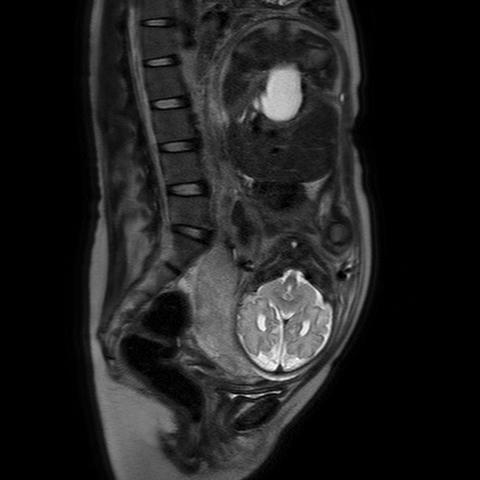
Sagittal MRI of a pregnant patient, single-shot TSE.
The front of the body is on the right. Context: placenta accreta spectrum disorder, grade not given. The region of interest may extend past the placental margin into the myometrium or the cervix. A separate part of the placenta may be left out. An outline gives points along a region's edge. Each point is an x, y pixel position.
At its thickest the placental region of interest measures about 35% of its long extent.
{"placental region of interest": "outline 226,235 208,250 180,287 190,303 194,334 191,341 184,342 178,356 193,371 215,383 239,387 265,384 246,364 234,338 234,268"}